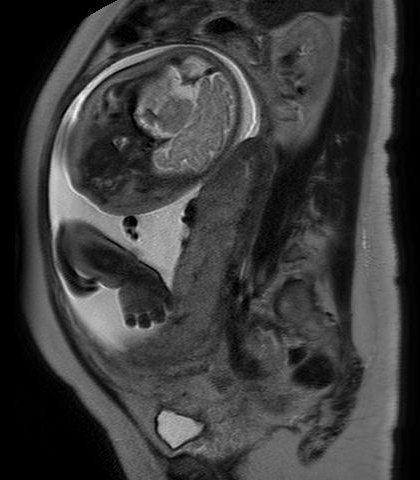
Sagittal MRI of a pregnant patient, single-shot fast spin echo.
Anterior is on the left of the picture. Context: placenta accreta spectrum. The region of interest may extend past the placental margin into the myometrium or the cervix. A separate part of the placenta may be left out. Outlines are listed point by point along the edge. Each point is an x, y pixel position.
Position of the placental region of interest: outline (251, 138) (270, 148) (269, 179) (204, 371) (162, 379) (124, 369) (113, 362) (162, 332) (176, 311) (178, 268) (195, 229) (200, 193).
Measurements: At its thickest the region measures about 25% of its long extent.